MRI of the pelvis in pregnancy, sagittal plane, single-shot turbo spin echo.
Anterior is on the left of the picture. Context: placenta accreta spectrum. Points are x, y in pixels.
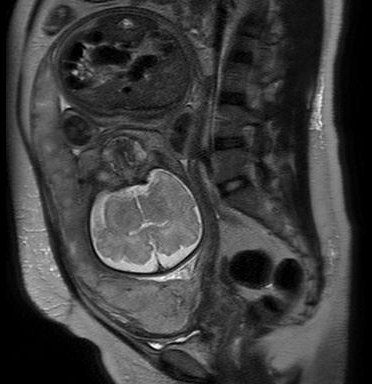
Position of the fetal trunk: (108, 54).
Position of the subcutaneous fat: (321, 180).
Position of the fetal brain: (113, 242) and (164, 256).
Position of the rectum or sigmoid colon: (253, 268) and (287, 276).
Position of the placenta: (141, 303).
Position of the cervix: (211, 312).